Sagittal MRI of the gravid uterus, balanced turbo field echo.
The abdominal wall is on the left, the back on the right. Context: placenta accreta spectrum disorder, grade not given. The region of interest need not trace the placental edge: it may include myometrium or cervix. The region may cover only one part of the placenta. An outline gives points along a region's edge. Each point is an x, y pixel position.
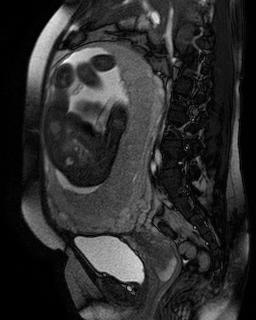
Position of the region of interest for placenta accreta: outline 118,39 127,40 132,48 145,49 155,74 163,80 163,111 148,167 151,202 144,223 173,241 178,271 167,281 157,278 121,237 84,235 60,227 46,209 45,181 50,162 56,181 65,190 81,194 101,187 112,171 127,128 130,95 114,54 89,41 108,43.
The region is at most about 20% as thick as it is long.